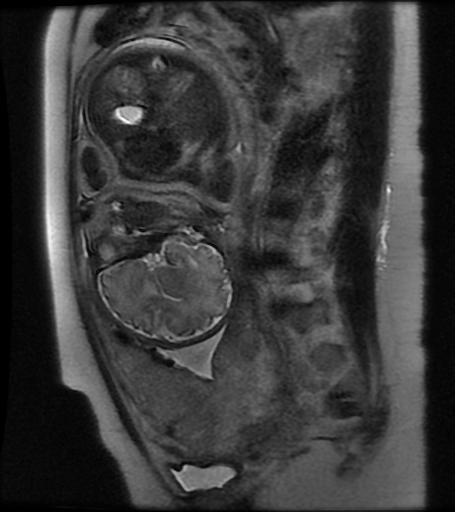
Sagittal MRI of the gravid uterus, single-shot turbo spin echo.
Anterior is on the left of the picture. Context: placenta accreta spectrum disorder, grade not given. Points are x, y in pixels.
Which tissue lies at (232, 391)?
Placenta.
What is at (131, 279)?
Fetal brain.
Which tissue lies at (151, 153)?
Fetal trunk.